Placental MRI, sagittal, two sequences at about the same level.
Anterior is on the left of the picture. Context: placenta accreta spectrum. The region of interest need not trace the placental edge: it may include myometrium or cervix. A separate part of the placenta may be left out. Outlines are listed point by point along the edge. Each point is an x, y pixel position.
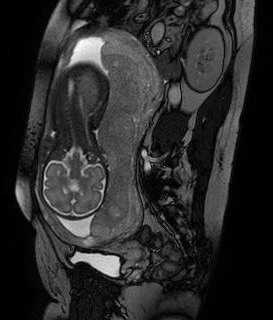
Image 1, BTFE (balanced gradient echo): placental region of interest, outline (111, 30) (125, 31) (146, 48) (161, 78) (163, 101) (137, 151) (136, 184) (143, 209) (137, 232) (103, 247) (85, 247) (92, 232) (90, 223) (104, 204) (110, 180) (98, 132) (111, 92) (111, 76) (102, 59) (104, 35).
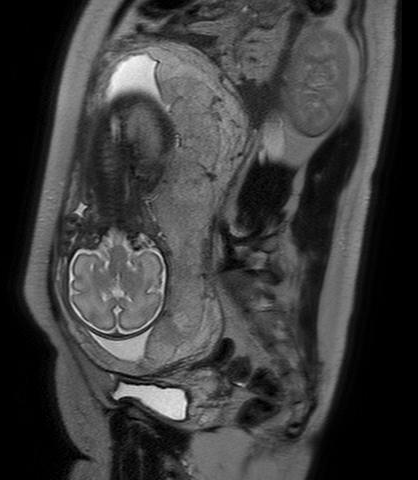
Image 2, single-shot TSE: region of interest, outline (173, 40) (211, 60) (232, 84) (249, 111) (251, 139) (213, 225) (211, 271) (223, 327) (213, 351) (172, 374) (129, 376) (139, 370) (164, 314) (174, 270) (155, 207) (183, 150) (157, 78) (155, 44).